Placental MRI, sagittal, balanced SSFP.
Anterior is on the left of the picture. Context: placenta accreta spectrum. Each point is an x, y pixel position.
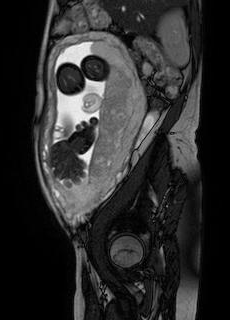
Position of the amniotic fluid: (75, 53) and (72, 109).
Position of the subcutaneous fat: (180, 147).
Position of the placenta: (100, 150).
Position of the fetal limb: (64, 160).
Position of the gluteal muscle: (165, 208).
Position of the hip bone: (133, 217).
Position of the femoral head: (126, 251).
Position of the hip or thigh muscle: (124, 299).